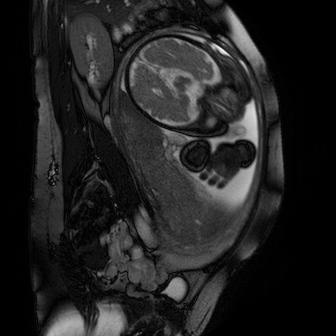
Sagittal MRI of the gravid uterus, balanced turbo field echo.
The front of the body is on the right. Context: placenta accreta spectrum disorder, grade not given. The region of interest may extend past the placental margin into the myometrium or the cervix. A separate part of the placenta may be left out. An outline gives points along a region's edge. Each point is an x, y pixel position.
Placenta accreta region of interest: outline (120, 89) (111, 89) (113, 132) (149, 208) (159, 252) (172, 267) (207, 263) (231, 244) (250, 203) (229, 215) (202, 200) (167, 159) (158, 129).
- The region spans about 55% of the picture's height.